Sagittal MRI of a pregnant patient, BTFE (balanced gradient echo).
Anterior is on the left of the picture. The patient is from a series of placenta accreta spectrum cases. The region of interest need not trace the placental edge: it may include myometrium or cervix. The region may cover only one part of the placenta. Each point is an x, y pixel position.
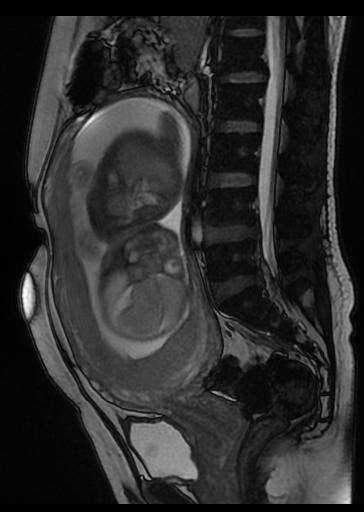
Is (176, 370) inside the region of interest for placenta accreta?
Yes, it lies within the region.
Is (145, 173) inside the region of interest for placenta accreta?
No, it is outside.
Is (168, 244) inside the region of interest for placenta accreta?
No, it lies outside the region.